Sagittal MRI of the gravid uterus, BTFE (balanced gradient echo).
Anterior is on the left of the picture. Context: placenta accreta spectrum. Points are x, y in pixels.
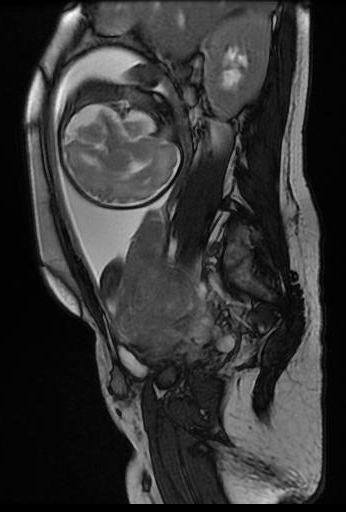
Position of the paraspinal muscle: (282, 56), (265, 117) and (258, 180).
Position of the fetal brain: (99, 187).
Position of the iliopsoas muscle: (199, 200).
Position of the placenta: (173, 306) and (144, 348).
Position of the gluteal muscle: (281, 344).
Position of the hip or thigh muscle: (162, 414).
Position of the subcutaneous fat: (282, 444).